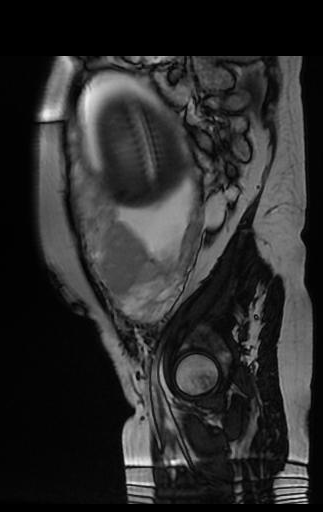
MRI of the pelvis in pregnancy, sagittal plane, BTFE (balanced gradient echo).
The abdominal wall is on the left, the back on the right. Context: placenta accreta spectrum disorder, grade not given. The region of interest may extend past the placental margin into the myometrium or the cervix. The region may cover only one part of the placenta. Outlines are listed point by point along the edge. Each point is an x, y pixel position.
Position of the region of interest for placenta accreta: outline (69, 120) (77, 128) (82, 164) (111, 200) (114, 218) (130, 231) (149, 259) (166, 266) (178, 258) (180, 240) (193, 211) (194, 191) (199, 189) (203, 226) (194, 261) (176, 304) (153, 325) (139, 325) (113, 307) (82, 250) (71, 186).
The region takes up about 6% of the picture's area. It spans about 40% of the picture's height.